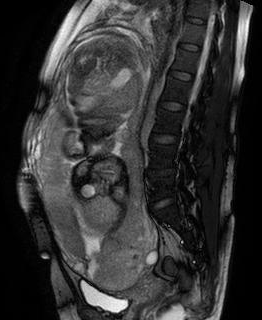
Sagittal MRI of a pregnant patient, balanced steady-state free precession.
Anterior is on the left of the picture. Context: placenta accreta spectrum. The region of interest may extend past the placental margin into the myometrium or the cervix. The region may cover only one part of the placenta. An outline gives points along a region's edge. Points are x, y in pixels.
- From top to bottom the placental region of interest covers roughly 60% of the picture.
Placental region of interest: outline (53, 109) (62, 116) (60, 154) (67, 164) (77, 231) (90, 257) (102, 252) (103, 242) (120, 231) (127, 216) (132, 193) (121, 147) (139, 128) (144, 200) (147, 214) (157, 226) (158, 258) (129, 289) (115, 293) (101, 289) (60, 257) (32, 162) (33, 139).